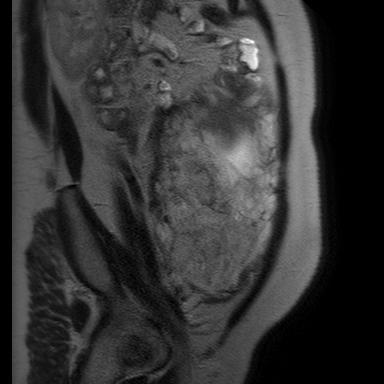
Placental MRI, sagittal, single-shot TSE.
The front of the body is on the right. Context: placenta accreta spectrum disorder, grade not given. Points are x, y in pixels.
{"subcutaneous fat": "(290, 36) and (300, 195)", "maternal bowel": "(180, 44)", "placenta": "(164, 163) and (251, 188)", "iliopsoas muscle": "(133, 266)", "gluteal muscle": "(48, 338)"}